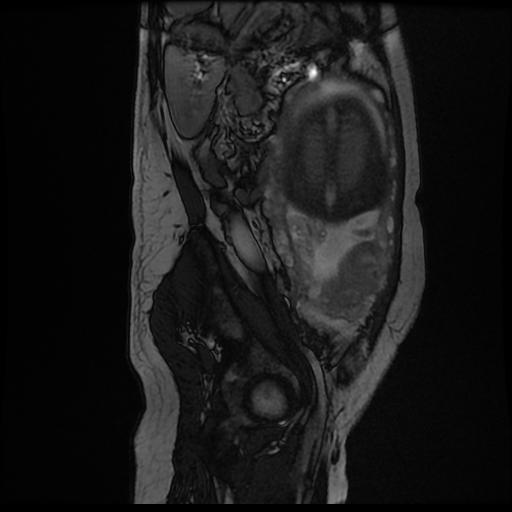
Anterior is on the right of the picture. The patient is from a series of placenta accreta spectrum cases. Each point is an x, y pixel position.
Sagittal MRI of the gravid uterus, balanced turbo field echo.
Maternal bowel: (242, 100).
Gluteal muscle: (197, 310).
Iliopsoas muscle: (284, 332).
Hip bone: (237, 352).
Subcutaneous fat: (160, 375).